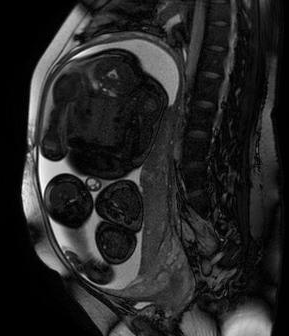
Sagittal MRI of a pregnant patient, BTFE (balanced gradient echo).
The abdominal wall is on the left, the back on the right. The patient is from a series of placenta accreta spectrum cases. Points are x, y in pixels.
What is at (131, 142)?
Fetal trunk.
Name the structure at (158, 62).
Amniotic fluid.
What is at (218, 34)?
Maternal vertebral body.
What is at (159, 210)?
Placenta.
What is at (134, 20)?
Maternal bowel.